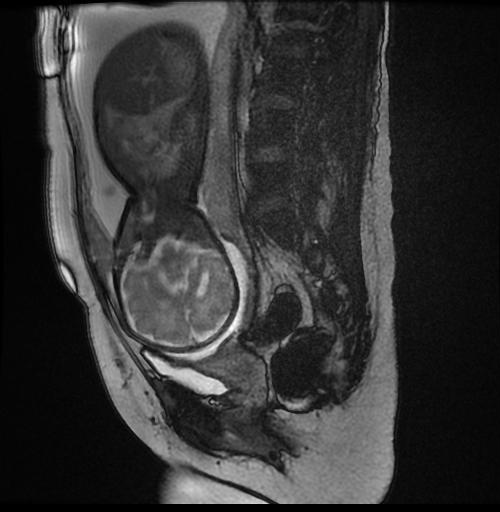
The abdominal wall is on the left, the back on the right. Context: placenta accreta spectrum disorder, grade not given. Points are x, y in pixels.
Sagittal MRI of the gravid uterus, BTFE (balanced gradient echo).
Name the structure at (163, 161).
Fetal trunk.
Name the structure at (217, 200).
Placenta.
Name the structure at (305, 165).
Maternal vertebral body.
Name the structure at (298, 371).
Rectum or sigmoid colon.
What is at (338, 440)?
Subcutaneous fat.